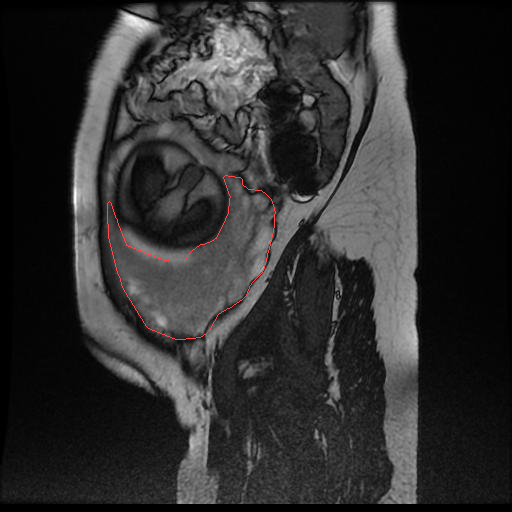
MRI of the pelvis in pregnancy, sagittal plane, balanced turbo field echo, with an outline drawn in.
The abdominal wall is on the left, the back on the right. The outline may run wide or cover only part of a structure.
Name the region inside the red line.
The placental region of interest. From top to bottom the region covers roughly 30% of the picture. It takes up about 5% of the picture's area.